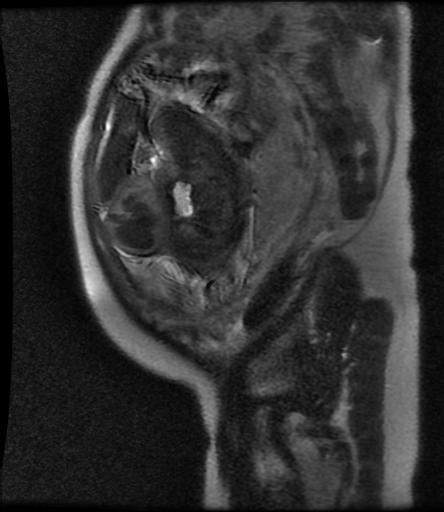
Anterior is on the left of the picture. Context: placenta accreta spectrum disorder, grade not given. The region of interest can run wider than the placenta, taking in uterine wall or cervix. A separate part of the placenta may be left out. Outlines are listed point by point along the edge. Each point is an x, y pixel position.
Sagittal MRI of the gravid uterus, single-shot turbo spin echo (ssh-TSE).
Position of the placenta accreta region of interest: outline 275,61 297,91 313,126 316,168 307,211 293,240 279,256 260,262 255,225 259,186 253,157 282,123 284,95.
Measurements: The region spans about 40% of the picture's height. It is at most about 30% as thick as it is long.